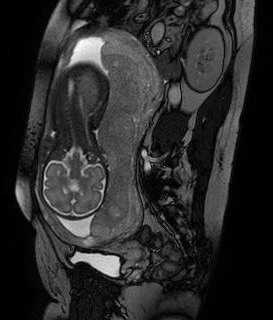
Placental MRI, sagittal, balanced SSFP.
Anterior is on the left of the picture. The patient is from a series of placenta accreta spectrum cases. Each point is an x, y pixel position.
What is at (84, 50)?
Amniotic fluid.
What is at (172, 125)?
Iliopsoas muscle.
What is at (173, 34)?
Maternal bowel.
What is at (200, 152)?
Paraspinal muscle.
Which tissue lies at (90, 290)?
Pubic bone.